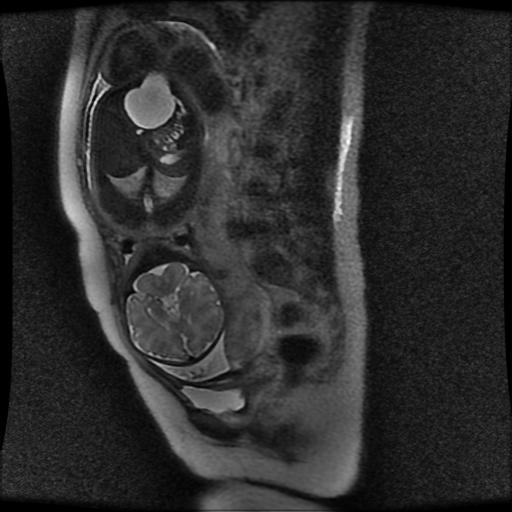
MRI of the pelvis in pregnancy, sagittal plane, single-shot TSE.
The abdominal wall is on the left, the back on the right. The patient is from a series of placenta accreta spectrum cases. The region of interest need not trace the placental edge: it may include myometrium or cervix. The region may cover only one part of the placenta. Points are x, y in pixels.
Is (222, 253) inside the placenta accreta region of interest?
Yes, it lies within the region.
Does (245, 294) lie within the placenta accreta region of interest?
Yes, it is inside.
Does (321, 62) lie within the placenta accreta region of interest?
No, it lies outside the region.